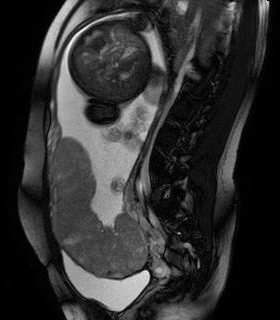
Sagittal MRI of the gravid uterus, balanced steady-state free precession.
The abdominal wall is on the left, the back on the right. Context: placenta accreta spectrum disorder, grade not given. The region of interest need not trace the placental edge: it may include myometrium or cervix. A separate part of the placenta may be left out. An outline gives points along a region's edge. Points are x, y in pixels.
From top to bottom the placenta accreta region of interest covers roughly 45% of the picture.
Placenta accreta region of interest: outline (60, 136) (85, 147) (95, 188) (90, 210) (104, 227) (116, 231) (118, 217) (133, 211) (160, 233) (162, 252) (151, 268) (125, 277) (101, 276) (64, 251) (49, 220) (47, 148).